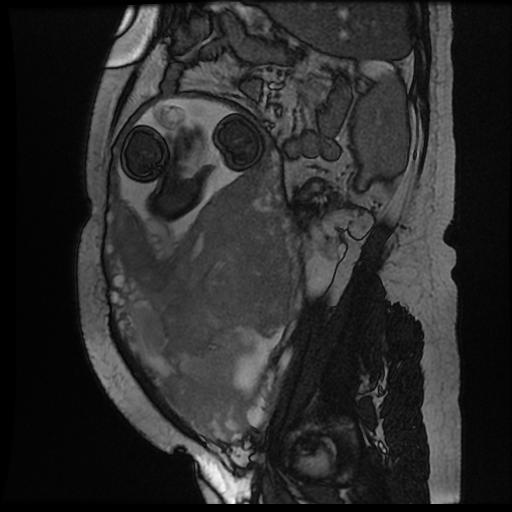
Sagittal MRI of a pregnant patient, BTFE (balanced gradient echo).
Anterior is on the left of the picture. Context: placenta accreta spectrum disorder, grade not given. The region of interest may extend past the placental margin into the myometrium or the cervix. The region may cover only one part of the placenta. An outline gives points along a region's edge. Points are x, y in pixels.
Placental region of interest: outline 273,146 285,169 299,246 299,314 264,422 257,431 217,443 182,415 120,332 103,261 109,185 115,166 120,201 164,262 203,205.
- The region takes up about 14% of the picture's area.
- It spans about 60% of the picture's height.